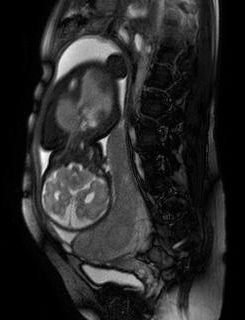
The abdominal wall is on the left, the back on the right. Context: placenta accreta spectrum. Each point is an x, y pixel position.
Sagittal MRI of a pregnant patient, balanced SSFP.
{"amniotic fluid": "(83, 49)", "fetal trunk": "(66, 111)", "maternal vertebral body": "(151, 162)", "placenta": "(97, 255)"}